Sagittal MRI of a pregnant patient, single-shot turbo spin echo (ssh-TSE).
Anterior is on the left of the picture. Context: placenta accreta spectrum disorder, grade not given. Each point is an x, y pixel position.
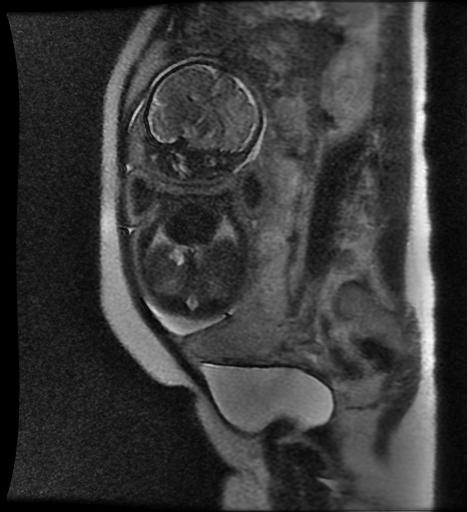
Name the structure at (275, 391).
Maternal bladder.
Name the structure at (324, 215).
Iliopsoas muscle.
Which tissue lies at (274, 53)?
Maternal bowel.
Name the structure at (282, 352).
Myometrium.
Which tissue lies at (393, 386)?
Rectum or sigmoid colon.